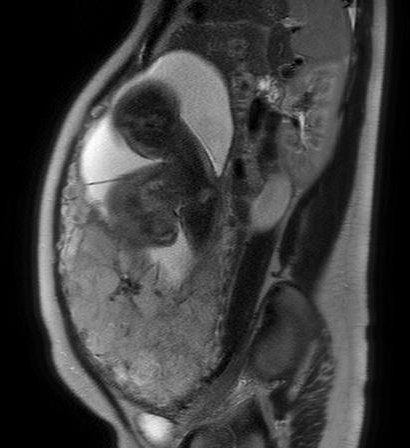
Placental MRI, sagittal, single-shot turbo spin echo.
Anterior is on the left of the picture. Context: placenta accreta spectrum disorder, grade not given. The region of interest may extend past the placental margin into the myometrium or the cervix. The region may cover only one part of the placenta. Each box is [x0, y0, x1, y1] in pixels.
From top to bottom the placenta accreta region of interest covers roughly 45% of the picture.
Position of the placenta accreta region of interest: box [60, 214, 236, 414].